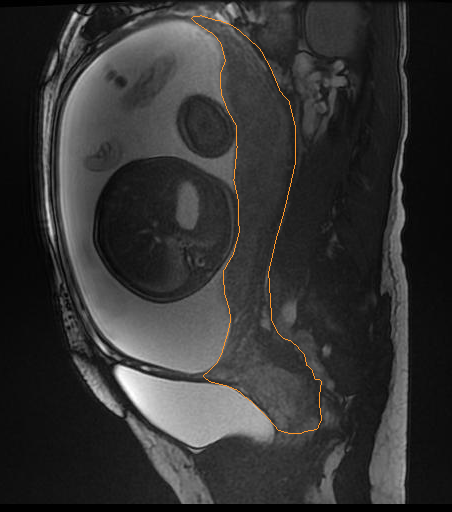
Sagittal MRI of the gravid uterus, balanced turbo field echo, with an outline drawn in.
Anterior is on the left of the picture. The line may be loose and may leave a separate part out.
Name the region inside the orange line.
The placental region of interest. It is at most about 15% as thick as it is long. From top to bottom the region covers roughly 80% of the picture.